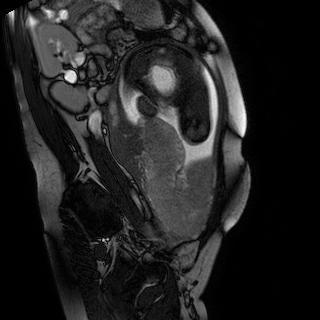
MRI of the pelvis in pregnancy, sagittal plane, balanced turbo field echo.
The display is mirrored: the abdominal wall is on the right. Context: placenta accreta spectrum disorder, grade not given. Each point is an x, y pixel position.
{"maternal bowel": "(93, 30)", "maternal liver": "(46, 34)", "maternal kidney": "(73, 98)", "fetal limb": "(197, 107)", "placenta": "(128, 145) and (186, 207)", "pubic bone": "(159, 266)"}